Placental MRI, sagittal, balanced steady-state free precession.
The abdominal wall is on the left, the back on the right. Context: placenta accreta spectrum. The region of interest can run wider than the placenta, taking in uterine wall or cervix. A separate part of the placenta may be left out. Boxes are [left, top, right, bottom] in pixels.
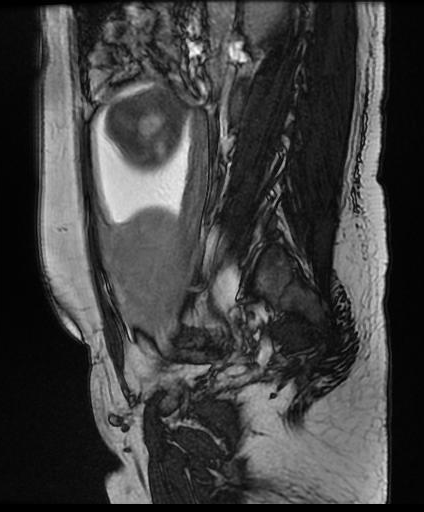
- The region of interest for placenta accreta takes up about 4% of the picture's area.
- It is at most about 70% as thick as it is long.
Position of the region of interest for placenta accreta: box [95, 207, 198, 332].